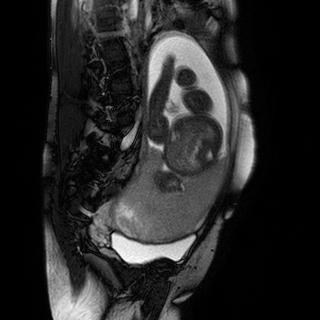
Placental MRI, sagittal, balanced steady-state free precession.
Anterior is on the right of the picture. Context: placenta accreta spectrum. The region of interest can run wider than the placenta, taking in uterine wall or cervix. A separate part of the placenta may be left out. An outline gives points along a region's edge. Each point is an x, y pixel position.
Measurements: The region of interest for placenta accreta fills about 6% of the picture.
Region of interest for placenta accreta: outline (142, 145) (128, 181) (112, 198) (110, 217) (117, 230) (137, 242) (179, 240) (196, 231) (205, 218) (226, 178) (230, 156) (191, 180) (183, 190) (163, 193) (153, 181) (160, 169) (160, 153).